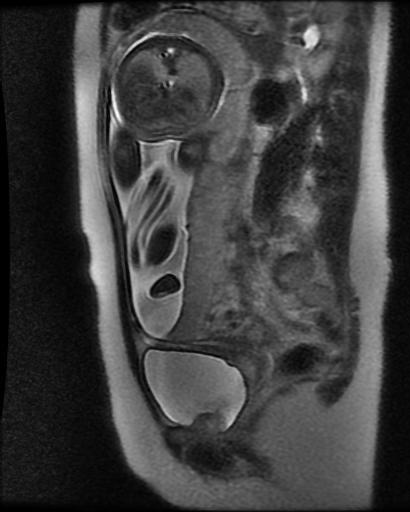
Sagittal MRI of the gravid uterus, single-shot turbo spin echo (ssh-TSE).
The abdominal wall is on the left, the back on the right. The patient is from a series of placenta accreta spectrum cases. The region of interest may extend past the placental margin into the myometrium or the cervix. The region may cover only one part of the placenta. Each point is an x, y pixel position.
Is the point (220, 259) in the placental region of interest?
Yes, it lies within the region.
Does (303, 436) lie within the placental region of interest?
No, it lies outside the region.